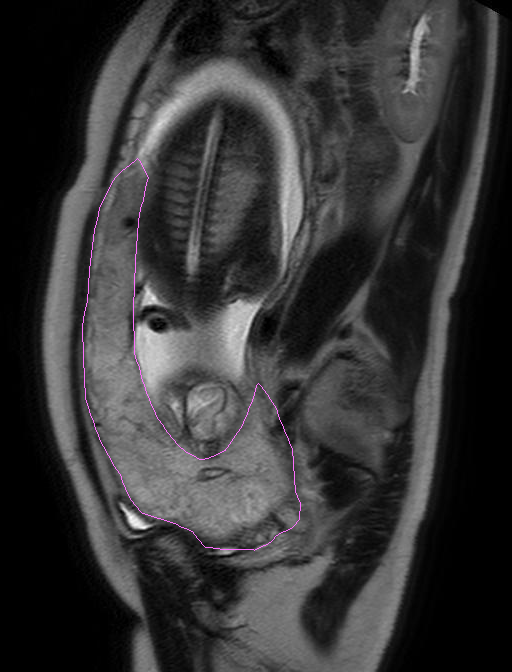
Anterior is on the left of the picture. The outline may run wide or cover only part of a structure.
Sagittal MRI of a pregnant patient, single-shot turbo spin echo (ssh-TSE), with an outline drawn in.
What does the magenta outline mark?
The placental region of interest. From top to bottom the region covers roughly 60% of the picture. It takes up about 9% of the picture's area.